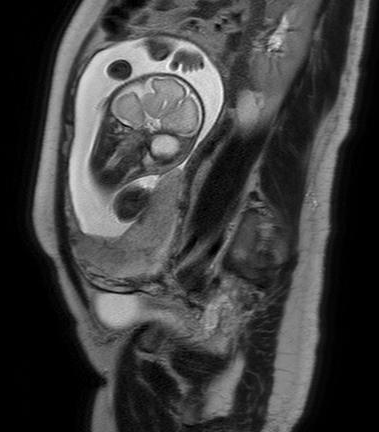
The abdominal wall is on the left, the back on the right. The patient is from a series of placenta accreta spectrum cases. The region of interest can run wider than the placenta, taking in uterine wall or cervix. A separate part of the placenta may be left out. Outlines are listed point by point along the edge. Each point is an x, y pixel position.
Sagittal MRI of a pregnant patient, single-shot TSE, slices from one side toward the other.
Image 1: placental region of interest, outline 176,172 193,175 169,274 152,290 97,288 73,256 67,233 116,239 146,211 161,181.
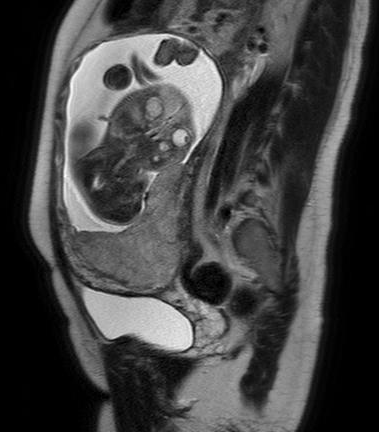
Image 2: region of interest, outline 190,164 197,164 191,188 190,240 179,264 185,298 174,303 148,295 104,291 86,284 71,272 61,246 57,212 68,227 78,232 117,234 132,229 145,215 146,200 159,174 174,166.
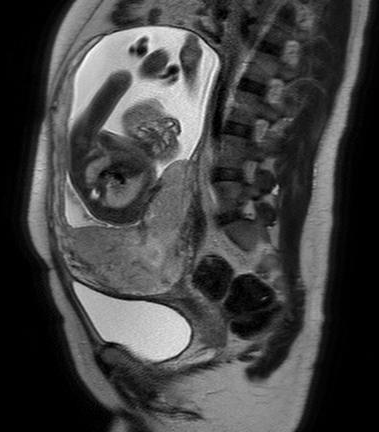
Image 3: region of interest, outline 185,160 196,161 187,271 192,288 214,303 222,323 202,331 177,309 145,298 112,297 80,282 68,269 53,225 59,214 73,228 139,227 166,166.
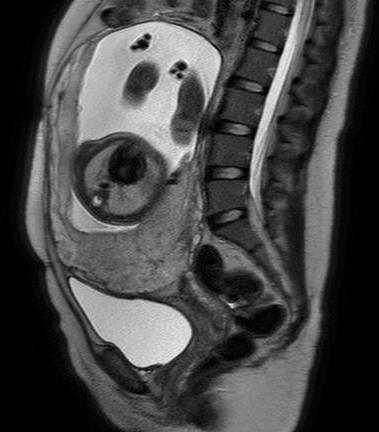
Image 4: region of interest, outline 91,40 93,52 77,91 66,212 81,233 134,231 167,180 197,159 204,217 189,272 222,304 228,321 221,332 194,328 170,304 102,289 61,261 50,223 50,105 57,74.
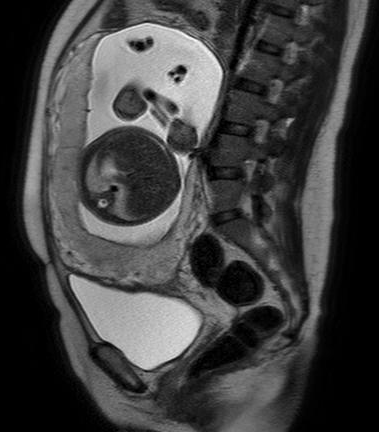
Image 5: region of interest, outline 91,34 100,36 90,52 86,73 85,121 75,186 77,220 89,235 112,243 149,248 166,238 178,217 192,160 206,205 203,224 189,240 182,256 184,266 195,279 189,293 129,291 64,265 53,241 48,209 47,146 54,95 74,48.
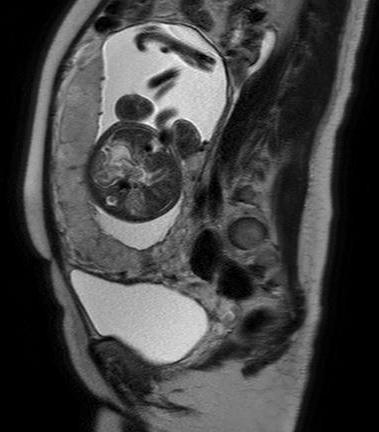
Image 6: region of interest, outline 99,43 99,108 93,112 94,137 81,164 85,214 106,238 147,249 167,238 189,200 193,236 177,287 120,283 74,271 60,253 47,176 50,104 68,61.
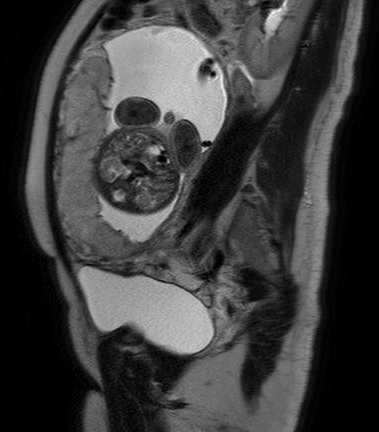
Image 7: region of interest, outline 95,42 107,60 108,84 90,165 97,214 130,243 173,235 194,275 194,289 141,272 110,272 75,258 61,233 55,147 63,89 81,50.
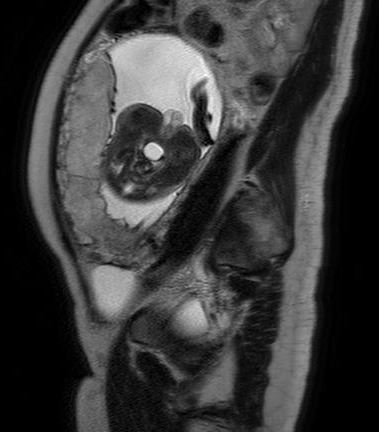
Image 8: region of interest, outline 100,54 108,54 114,66 114,87 96,188 111,223 145,232 137,264 93,259 76,248 58,187 56,152 68,87 82,59.
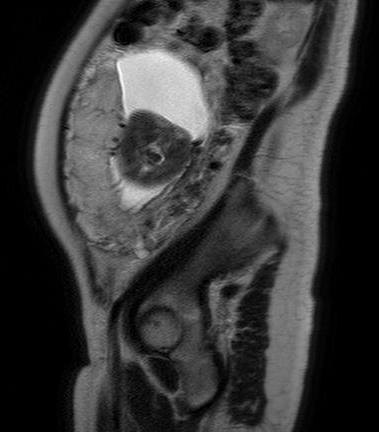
Image 9: region of interest, outline 112,60 119,93 110,150 113,198 128,215 158,197 146,216 149,244 126,254 96,246 76,224 62,169 73,94 86,69.
The region is largest on image 4.